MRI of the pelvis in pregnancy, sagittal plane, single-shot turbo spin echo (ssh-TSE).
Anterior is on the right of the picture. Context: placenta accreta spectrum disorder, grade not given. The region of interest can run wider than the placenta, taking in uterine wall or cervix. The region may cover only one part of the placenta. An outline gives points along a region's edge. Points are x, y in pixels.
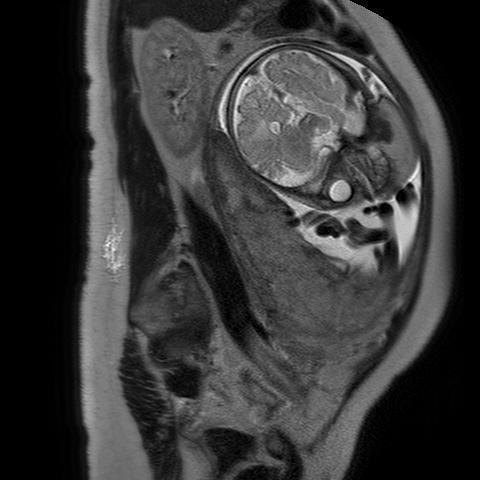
The region of interest for placenta accreta is at most about 35% as thick as it is long.
Region of interest for placenta accreta: outline 209,127 205,150 217,205 257,316 280,347 296,360 345,356 376,337 403,303 411,278 366,282 337,272 266,203 220,133.